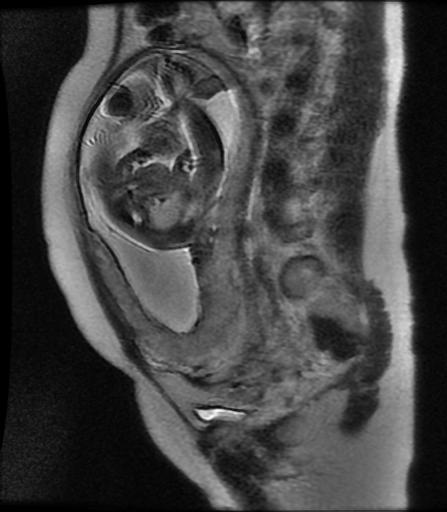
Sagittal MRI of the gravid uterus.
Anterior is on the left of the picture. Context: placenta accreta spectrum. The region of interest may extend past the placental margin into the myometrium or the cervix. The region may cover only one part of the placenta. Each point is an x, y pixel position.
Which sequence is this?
Single-shot turbo spin echo (ssh-TSE).
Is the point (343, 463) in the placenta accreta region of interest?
No, it lies outside the region.
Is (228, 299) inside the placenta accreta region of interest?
Yes.